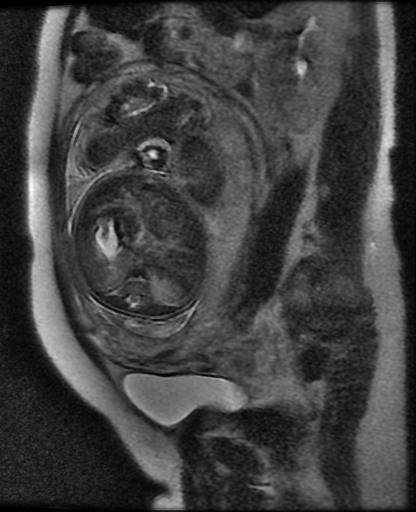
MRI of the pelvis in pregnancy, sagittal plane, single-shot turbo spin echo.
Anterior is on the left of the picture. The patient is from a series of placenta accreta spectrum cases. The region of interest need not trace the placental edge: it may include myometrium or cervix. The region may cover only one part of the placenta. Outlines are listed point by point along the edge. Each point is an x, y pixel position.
The region of interest for placenta accreta spans about 60% of the picture's height.
Position of the region of interest for placenta accreta: outline (151, 61) (181, 66) (213, 81) (244, 108) (263, 145) (264, 194) (249, 232) (231, 312) (217, 339) (199, 359) (184, 369) (168, 372) (134, 370) (104, 354) (96, 343) (96, 321) (97, 317) (116, 329) (146, 335) (180, 332) (195, 318) (213, 265) (215, 221) (223, 206) (226, 182) (208, 100) (201, 91) (178, 81) (134, 79) (111, 87) (72, 115) (92, 82) (120, 68).